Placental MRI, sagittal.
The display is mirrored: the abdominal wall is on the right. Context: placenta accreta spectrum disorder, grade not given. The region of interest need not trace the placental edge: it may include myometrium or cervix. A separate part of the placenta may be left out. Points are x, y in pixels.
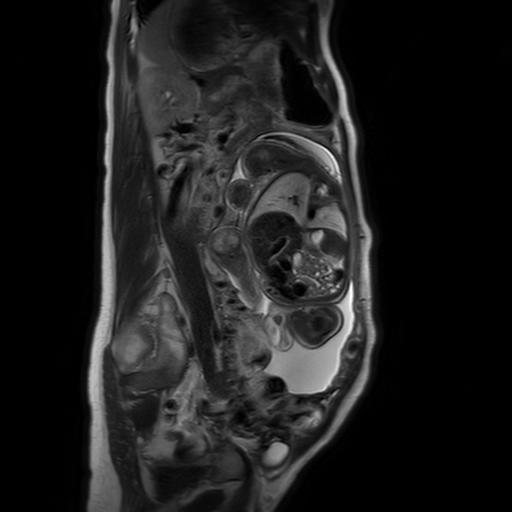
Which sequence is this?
Single-shot turbo spin echo (ssh-TSE).
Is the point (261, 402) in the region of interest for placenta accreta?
Yes, it lies within the region.
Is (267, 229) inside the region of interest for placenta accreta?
No.